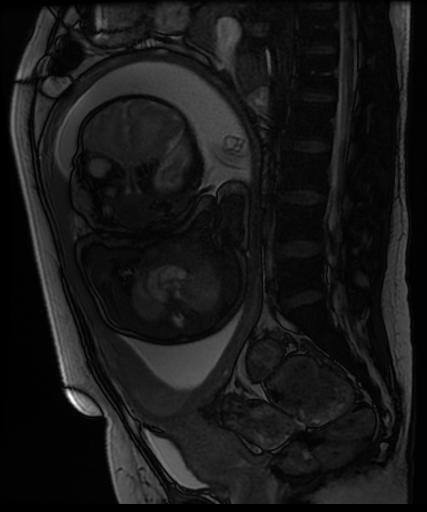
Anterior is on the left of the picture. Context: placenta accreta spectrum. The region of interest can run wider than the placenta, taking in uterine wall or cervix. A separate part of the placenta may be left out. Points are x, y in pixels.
MRI of the pelvis in pregnancy, sagittal plane, balanced steady-state free precession.
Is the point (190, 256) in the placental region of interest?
No, it is outside.
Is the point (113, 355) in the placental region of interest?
Yes.